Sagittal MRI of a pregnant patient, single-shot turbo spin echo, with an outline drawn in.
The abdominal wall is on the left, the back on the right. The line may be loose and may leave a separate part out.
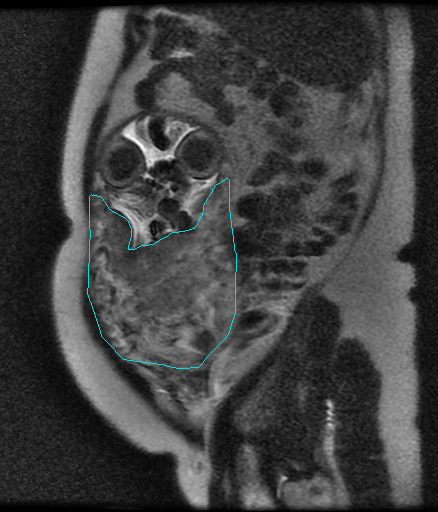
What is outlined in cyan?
The placental region of interest. It takes up about 8% of the picture's area. It spans about 35% of the picture's height.